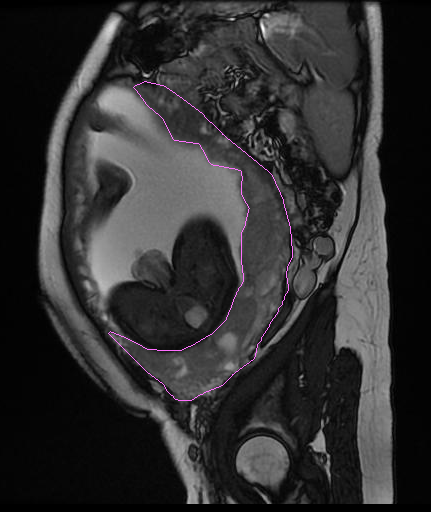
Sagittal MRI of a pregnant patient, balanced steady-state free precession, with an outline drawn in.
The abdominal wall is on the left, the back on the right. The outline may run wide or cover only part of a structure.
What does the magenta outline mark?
The placental region of interest. From top to bottom the region covers roughly 60% of the picture. It takes up about 7% of the picture's area.